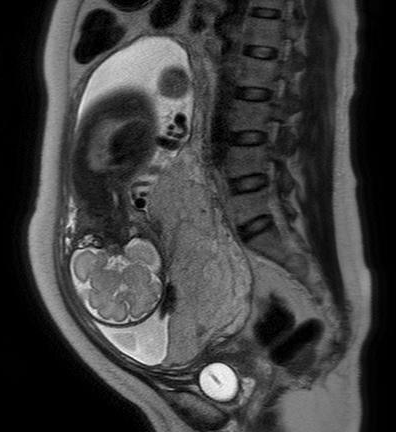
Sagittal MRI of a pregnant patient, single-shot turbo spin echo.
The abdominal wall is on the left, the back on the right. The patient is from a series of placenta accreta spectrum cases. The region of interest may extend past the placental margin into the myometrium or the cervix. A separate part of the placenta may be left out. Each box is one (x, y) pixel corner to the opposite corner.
Placental region of interest: box (149, 139) to (251, 375).
At its thickest the region measures about 35% of its long extent. It spans about 55% of the picture's height.